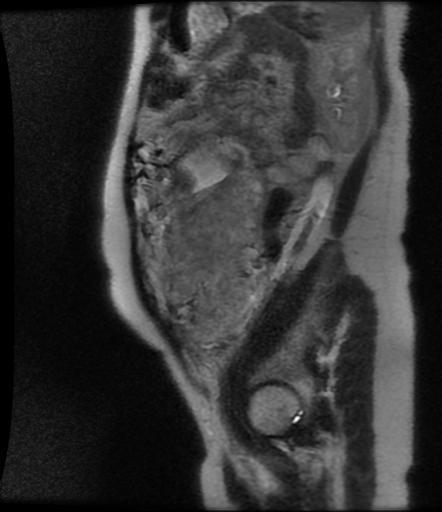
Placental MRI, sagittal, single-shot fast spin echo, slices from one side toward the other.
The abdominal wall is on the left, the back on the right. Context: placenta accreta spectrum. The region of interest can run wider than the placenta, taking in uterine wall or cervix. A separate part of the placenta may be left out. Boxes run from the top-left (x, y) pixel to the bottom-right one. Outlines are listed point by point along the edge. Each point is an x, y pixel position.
Image 1: placental region of interest, box (134, 170) to (266, 344).
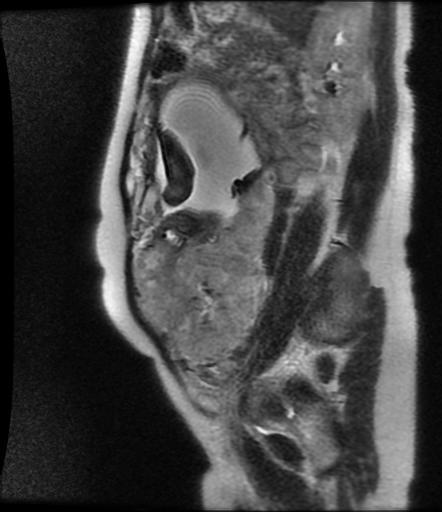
Image 2: region of interest, outline 273,171 261,257 269,292 249,347 233,376 194,372 168,355 140,319 130,262 155,239 172,252 212,243 238,216 240,195.
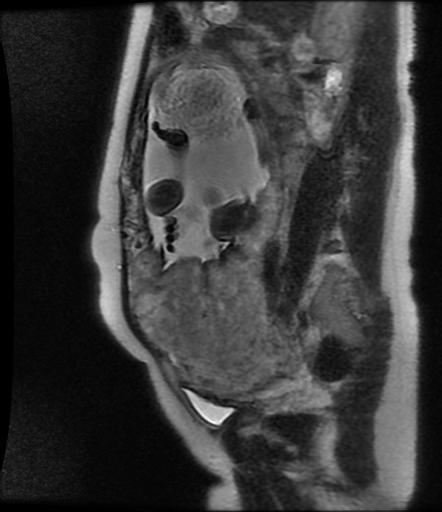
Image 3: region of interest, outline 276,180 280,217 264,251 265,302 297,343 298,361 287,383 251,394 215,394 184,376 131,320 129,262 143,249 155,250 160,273 182,258 199,265 220,259 260,220 261,198.
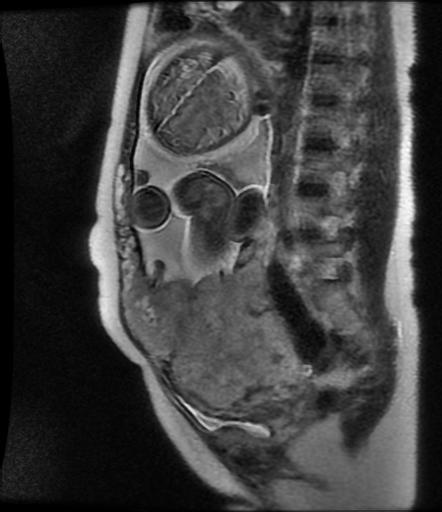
Image 4: region of interest, outline 271,225 278,237 266,285 307,367 309,387 289,409 268,416 213,417 125,329 123,280 132,268 155,290 179,280 194,286 214,275 230,278 251,265 262,229.
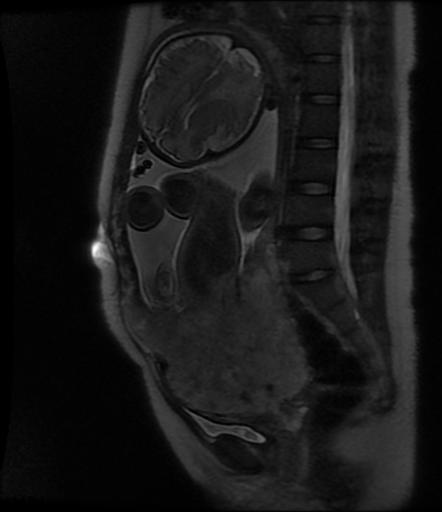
Image 5: region of interest, outline 274,215 292,330 311,376 303,399 290,405 301,412 303,431 285,441 257,427 206,418 174,399 119,315 127,292 154,310 174,308 216,324 230,318 253,247.
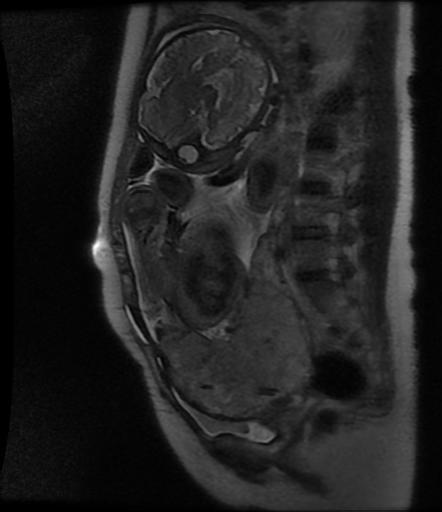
Image 6: region of interest, outline 275,227 277,262 312,333 306,384 270,410 211,413 187,400 167,376 159,326 228,341 247,305 259,244.
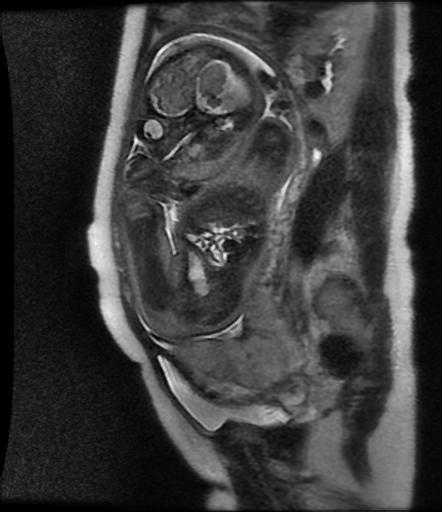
Image 7: region of interest, outline 288,245 288,285 310,347 301,375 265,396 218,401 191,384 175,355 195,341 240,339 249,307.